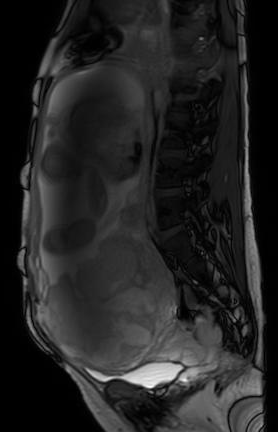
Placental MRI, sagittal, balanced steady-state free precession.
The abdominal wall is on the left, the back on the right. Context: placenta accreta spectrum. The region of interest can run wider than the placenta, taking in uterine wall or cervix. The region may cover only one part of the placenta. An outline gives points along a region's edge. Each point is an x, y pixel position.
Region of interest for placenta accreta: outline (145, 186) (149, 235) (173, 273) (174, 317) (191, 331) (209, 321) (219, 328) (200, 362) (150, 361) (108, 374) (68, 357) (49, 341) (36, 316) (31, 287) (38, 283) (48, 289) (63, 272) (72, 281) (75, 264) (96, 259) (103, 240) (121, 226) (129, 192).
- From top to bottom the region covers roughly 45% of the picture.
- It is at most about 60% as thick as it is long.